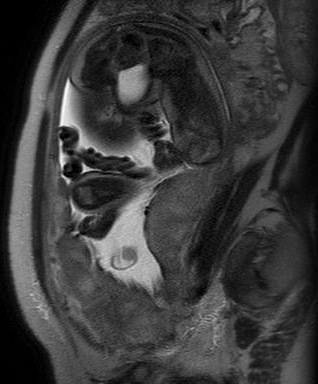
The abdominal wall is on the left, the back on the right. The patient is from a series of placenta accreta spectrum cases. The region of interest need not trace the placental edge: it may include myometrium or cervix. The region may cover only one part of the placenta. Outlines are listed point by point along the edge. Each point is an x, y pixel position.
Sagittal MRI of a pregnant patient, single-shot turbo spin echo.
Region of interest for placenta accreta: outline (232, 163) (193, 230) (184, 270) (192, 307) (186, 330) (164, 350) (142, 353) (108, 349) (90, 340) (59, 303) (48, 278) (46, 245) (51, 235) (57, 230) (74, 234) (87, 246) (89, 264) (98, 274) (160, 310) (166, 305) (168, 276) (146, 234) (148, 207) (163, 185) (179, 174).
- The region takes up about 12% of the picture's area.
- It spans about 50% of the picture's height.